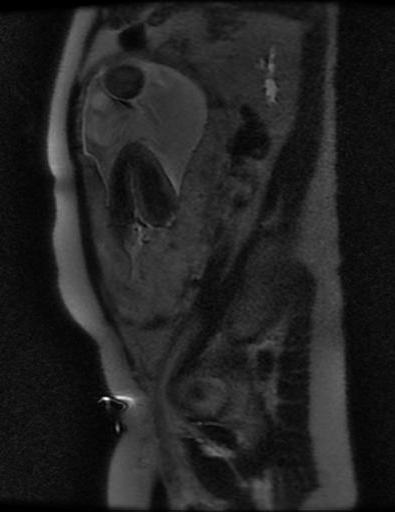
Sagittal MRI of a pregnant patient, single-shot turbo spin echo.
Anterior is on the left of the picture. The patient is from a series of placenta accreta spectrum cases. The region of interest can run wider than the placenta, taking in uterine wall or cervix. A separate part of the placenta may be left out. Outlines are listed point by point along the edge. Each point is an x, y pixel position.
Position of the placenta accreta region of interest: outline 216,109 227,113 231,161 201,283 182,318 154,326 132,323 116,311 95,264 81,159 86,156 95,161 102,177 103,204 125,255 128,287 140,279 142,242 153,232 169,231 174,226 186,176.
- From top to bottom the region covers roughly 40% of the picture.